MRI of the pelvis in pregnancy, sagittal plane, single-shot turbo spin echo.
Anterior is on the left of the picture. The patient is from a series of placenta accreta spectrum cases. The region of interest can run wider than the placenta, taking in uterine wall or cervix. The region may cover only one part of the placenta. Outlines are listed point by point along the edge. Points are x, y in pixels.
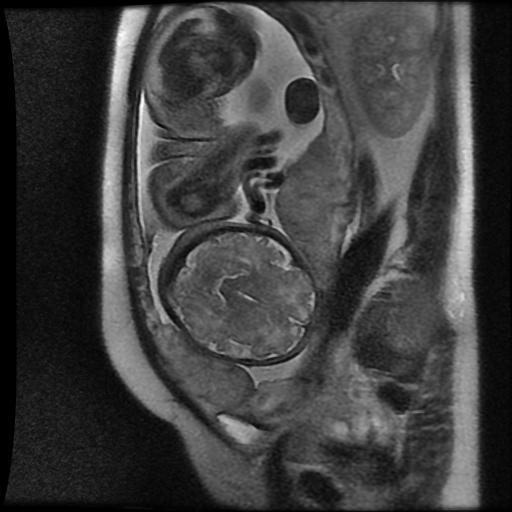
The placenta accreta region of interest spans about 60% of the picture's height. It takes up about 6% of the picture's area.
Position of the placenta accreta region of interest: outline 330,128 350,147 356,206 346,220 324,329 310,358 309,390 281,426 261,427 184,388 152,336 167,324 187,346 244,370 256,388 301,375 320,303 318,284 279,219 276,198 305,150.